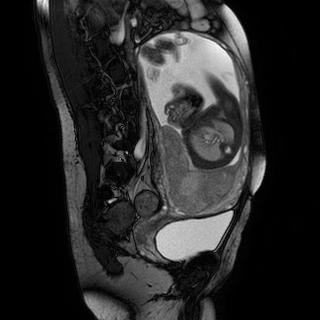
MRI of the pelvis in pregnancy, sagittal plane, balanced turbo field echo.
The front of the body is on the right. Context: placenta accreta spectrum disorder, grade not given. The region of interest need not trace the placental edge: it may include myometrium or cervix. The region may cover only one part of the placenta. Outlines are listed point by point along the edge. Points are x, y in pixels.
Position of the placenta accreta region of interest: outline 153,123 152,175 162,210 140,219 135,236 143,246 172,220 196,219 227,210 241,193 246,176 245,151 230,167 207,172 188,170 178,134 171,127.
- The region takes up about 6% of the picture's area.